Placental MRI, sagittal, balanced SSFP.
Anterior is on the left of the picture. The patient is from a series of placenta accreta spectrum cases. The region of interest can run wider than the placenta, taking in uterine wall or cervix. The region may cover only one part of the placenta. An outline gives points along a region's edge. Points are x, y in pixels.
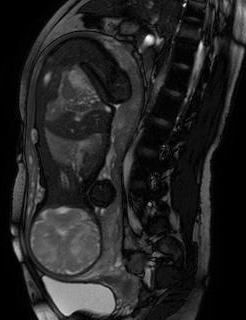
Position of the placenta accreta region of interest: outline (106, 38) (116, 40) (127, 50) (140, 70) (143, 88) (143, 104) (138, 124) (123, 156) (122, 262) (126, 271) (139, 281) (136, 297) (126, 305) (110, 285) (81, 280) (97, 262) (105, 245) (104, 214) (115, 202) (118, 193) (113, 175) (117, 158) (116, 128) (120, 109) (133, 96) (133, 82) (118, 56) (103, 42).
- The region fills about 6% of the picture.
- It is at most about 10% as thick as it is long.